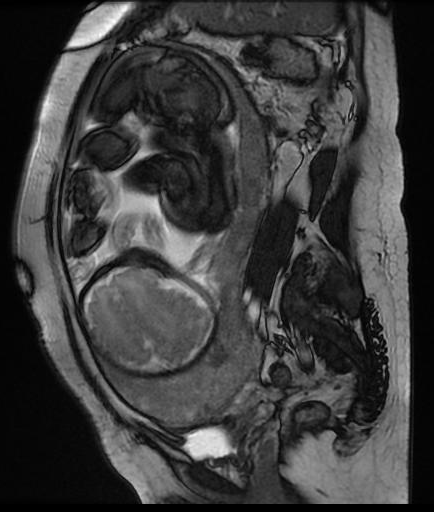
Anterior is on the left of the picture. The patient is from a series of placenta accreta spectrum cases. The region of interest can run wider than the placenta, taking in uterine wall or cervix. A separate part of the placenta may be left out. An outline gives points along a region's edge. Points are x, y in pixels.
Sagittal MRI of the gravid uterus, BTFE (balanced gradient echo).
Position of the placenta accreta region of interest: outline (215, 59) (233, 73) (242, 86) (256, 113) (267, 153) (268, 199) (245, 268) (242, 290) (243, 302) (263, 350) (256, 375) (221, 416) (200, 426) (176, 431) (133, 411) (117, 395) (95, 358) (130, 377) (158, 380) (195, 368) (214, 351) (223, 307) (223, 286) (211, 269) (242, 205) (243, 183) (236, 100).
The region takes up about 6% of the picture's area. It is at most about 15% as thick as it is long.